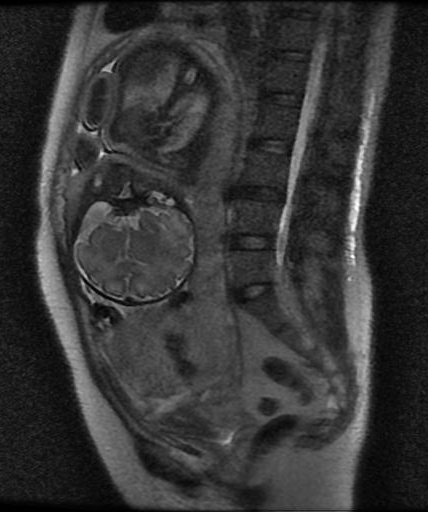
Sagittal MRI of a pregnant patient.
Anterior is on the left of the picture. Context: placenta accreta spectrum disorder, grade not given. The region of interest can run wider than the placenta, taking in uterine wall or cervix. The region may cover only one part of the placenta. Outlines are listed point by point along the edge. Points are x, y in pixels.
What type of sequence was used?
Single-shot fast spin echo.
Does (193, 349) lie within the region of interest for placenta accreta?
Yes, it is inside.
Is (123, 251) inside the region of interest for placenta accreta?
No.
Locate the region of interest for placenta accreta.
Region of interest for placenta accreta: outline 222,103 233,162 223,247 238,387 248,418 209,442 175,438 139,422 102,369 98,339 135,309 192,298 199,262 195,196.